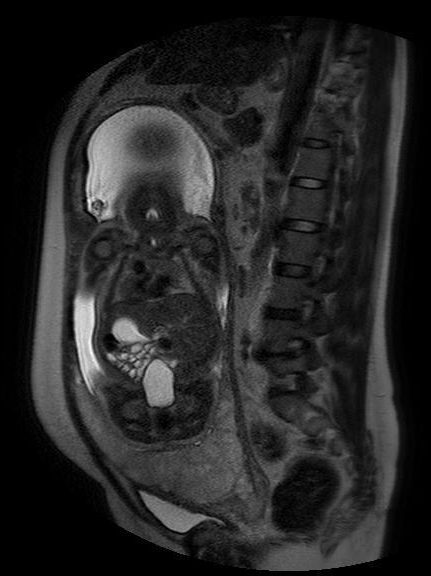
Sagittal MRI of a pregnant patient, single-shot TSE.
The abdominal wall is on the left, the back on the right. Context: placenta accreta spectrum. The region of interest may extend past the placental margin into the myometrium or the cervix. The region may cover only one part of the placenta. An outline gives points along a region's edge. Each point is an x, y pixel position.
Placenta accreta region of interest: outline 231,365 238,432 259,488 260,512 249,517 227,507 177,501 133,482 92,440 75,404 72,380 128,449 177,452 203,441 212,428 221,384.
The region spans about 25% of the picture's height. It fills about 4% of the picture.